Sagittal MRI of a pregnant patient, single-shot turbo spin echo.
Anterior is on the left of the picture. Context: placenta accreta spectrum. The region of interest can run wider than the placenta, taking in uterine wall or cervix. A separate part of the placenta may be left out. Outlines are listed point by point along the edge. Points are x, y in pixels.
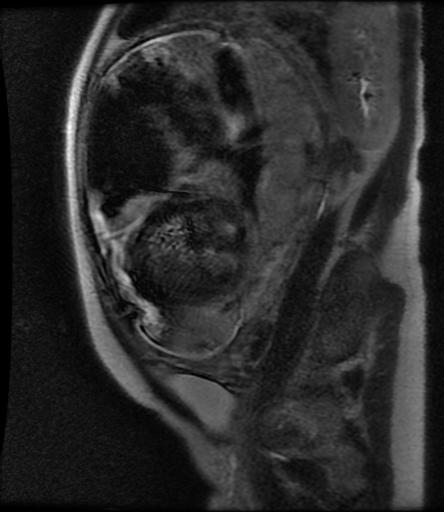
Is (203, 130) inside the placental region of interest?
No.
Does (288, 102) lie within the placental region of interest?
Yes, it lies within the region.
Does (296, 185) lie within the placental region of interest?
Yes, it is inside.
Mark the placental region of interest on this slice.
Placental region of interest: outline 251,33 270,36 299,67 317,100 326,144 312,218 273,308 256,370 243,382 229,384 195,375 195,365 226,351 238,338 260,266 263,211 259,186 268,144 265,102 249,49.